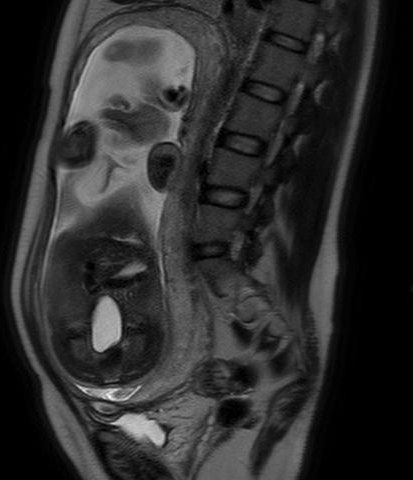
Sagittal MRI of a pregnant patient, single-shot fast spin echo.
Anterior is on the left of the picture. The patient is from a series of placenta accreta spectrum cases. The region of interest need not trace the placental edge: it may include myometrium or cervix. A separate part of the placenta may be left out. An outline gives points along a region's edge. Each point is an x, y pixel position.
Measurements: From top to bottom the region of interest for placenta accreta covers roughly 85% of the picture.
Position of the region of interest for placenta accreta: outline 160,5 192,5 222,31 227,67 196,144 193,199 187,232 192,267 208,304 212,338 204,359 181,387 161,399 124,403 139,392 171,353 174,331 160,233 166,206 184,171 183,134 198,79 198,47 184,32 173,27 135,22 87,47 88,35 112,14.